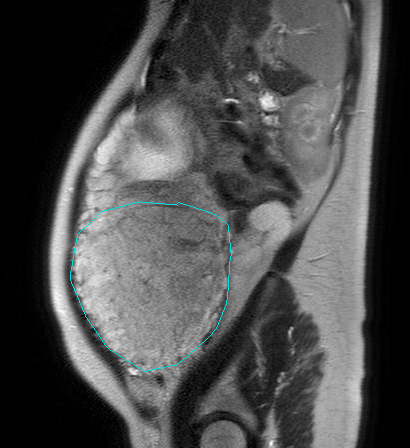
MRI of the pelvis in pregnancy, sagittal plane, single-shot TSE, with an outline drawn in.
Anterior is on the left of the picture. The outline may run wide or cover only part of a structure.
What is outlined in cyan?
The placenta accreta region of interest. At its thickest the region measures about 90% of its long extent. It fills about 11% of the picture.